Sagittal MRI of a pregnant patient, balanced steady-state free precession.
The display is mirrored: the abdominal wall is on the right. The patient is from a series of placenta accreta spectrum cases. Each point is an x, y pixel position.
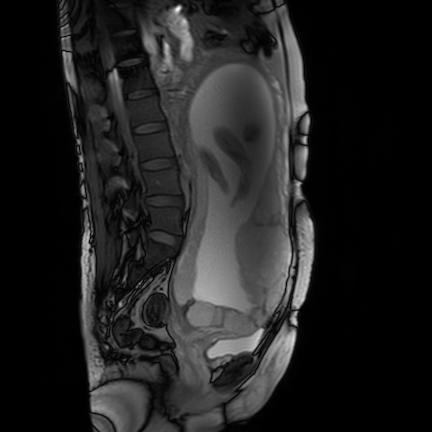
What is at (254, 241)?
Placenta.
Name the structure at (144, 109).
Maternal vertebral body.
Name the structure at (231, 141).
Fetal limb.
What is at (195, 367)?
Cervix.
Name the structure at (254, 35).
Maternal bowel.